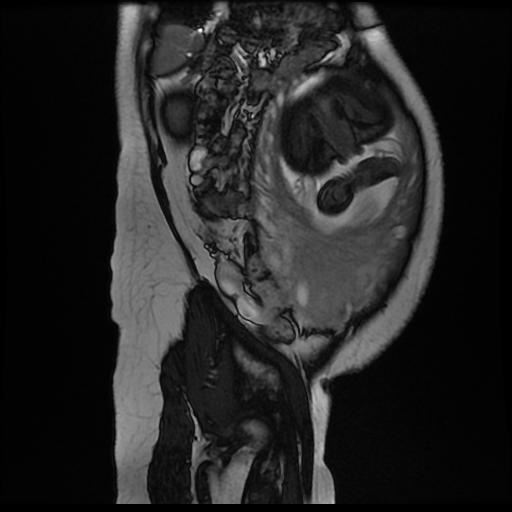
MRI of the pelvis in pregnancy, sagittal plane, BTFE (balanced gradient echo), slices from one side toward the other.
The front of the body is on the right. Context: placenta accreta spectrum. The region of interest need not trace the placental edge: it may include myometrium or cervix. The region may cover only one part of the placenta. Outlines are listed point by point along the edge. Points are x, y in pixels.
Image 1: placental region of interest, outline 269,103 255,153 254,230 300,331 337,335 374,302 415,224 422,189 415,139 406,121 408,161 383,215 361,229 319,235 275,164 278,118.
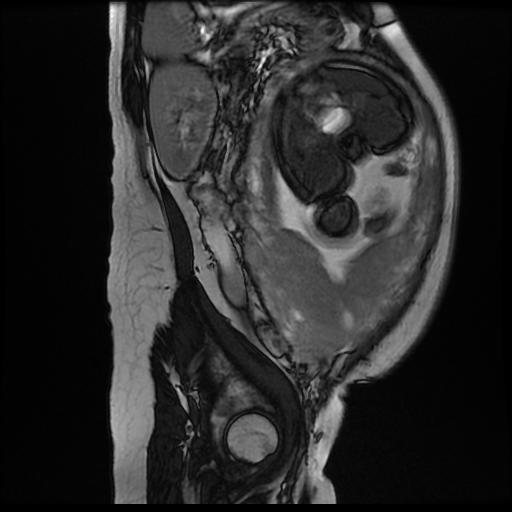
Image 2: region of interest, outline 262,115 238,162 235,178 241,195 233,210 245,231 244,258 268,318 279,330 292,360 310,366 309,375 375,332 400,304 422,264 437,221 438,171 433,163 423,164 409,227 357,258 343,284 348,313 356,316 356,328 346,330 339,286 328,281 321,257 275,224 273,165 265,149.
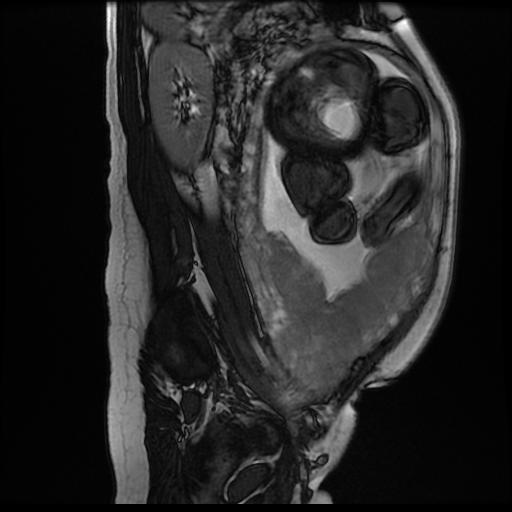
Image 3: region of interest, outline 424,221 372,254 369,280 331,305 318,271 284,236 252,221 238,224 241,263 268,342 298,389 330,393 422,294 435,264.
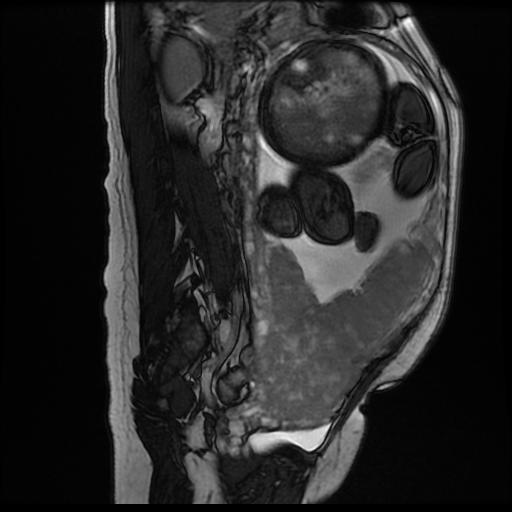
Image 4: region of interest, outline 248,224 243,253 256,359 249,391 227,418 240,435 256,427 317,427 332,420 364,369 388,351 430,297 437,266 414,239 398,243 375,261 363,283 319,307 290,251.
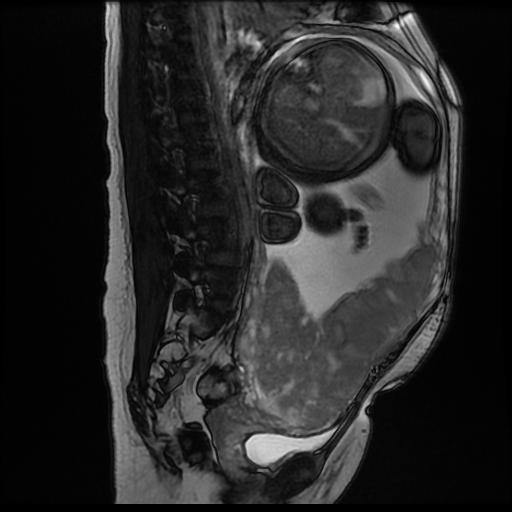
Image 5: region of interest, outline 255,239 232,349 240,388 204,419 216,440 238,445 250,432 299,437 334,424 430,310 442,276 438,255 425,243 388,262 370,285 348,292 312,321 283,265 276,257 266,261.
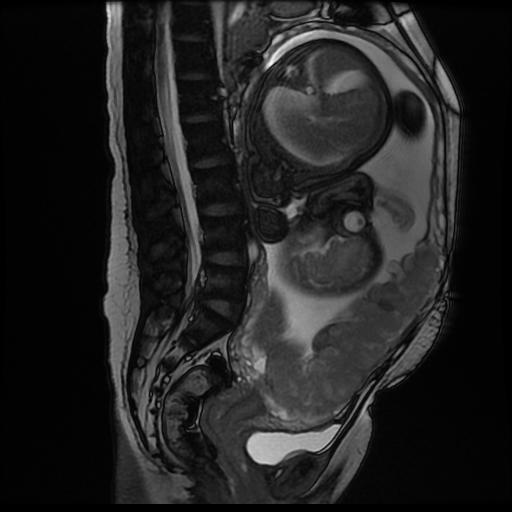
Image 6: region of interest, outline 426,238 403,256 399,280 371,285 371,296 354,303 352,321 316,334 314,357 303,363 300,342 280,335 281,296 275,288 267,295 266,264 258,261 240,322 227,341 232,385 203,401 207,430 225,436 244,428 315,429 337,415 431,308 443,263.
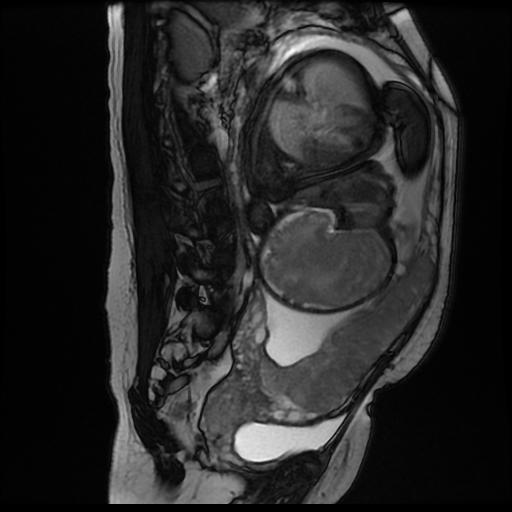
Image 7: region of interest, outline 425,249 373,312 354,315 319,350 284,368 263,350 266,309 254,290 231,344 233,365 210,390 198,428 223,442 244,421 305,423 338,407 424,301 432,275.
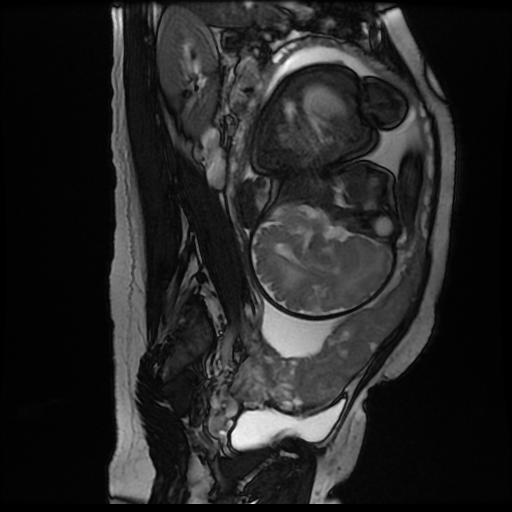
Image 8: region of interest, outline 421,240 387,299 348,317 314,355 281,358 256,334 231,392 237,404 258,408 266,401 302,418 330,405 410,308 423,273.
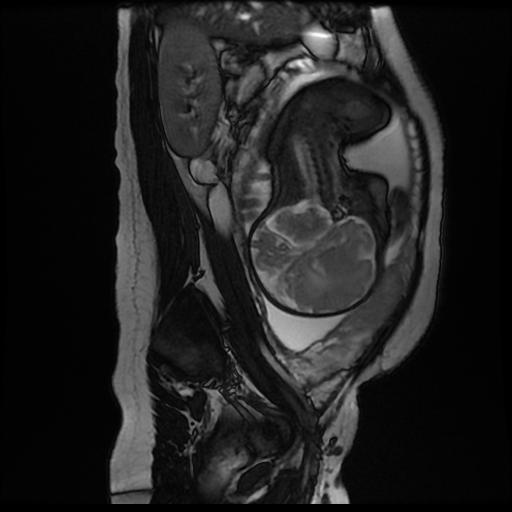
Image 9: region of interest, outline 411,238 365,304 331,334 294,356 275,347 278,362 297,383 317,383 355,365 401,300 412,269.